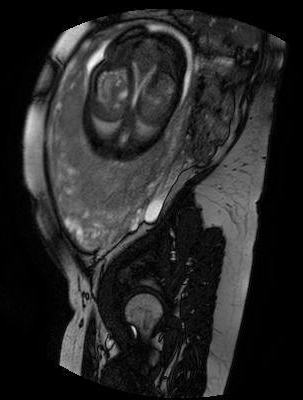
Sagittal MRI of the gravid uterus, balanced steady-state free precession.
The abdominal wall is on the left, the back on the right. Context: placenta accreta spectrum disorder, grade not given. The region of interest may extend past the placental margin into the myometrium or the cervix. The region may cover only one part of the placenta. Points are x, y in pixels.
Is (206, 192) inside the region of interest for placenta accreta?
No.
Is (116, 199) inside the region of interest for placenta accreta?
Yes, it lies within the region.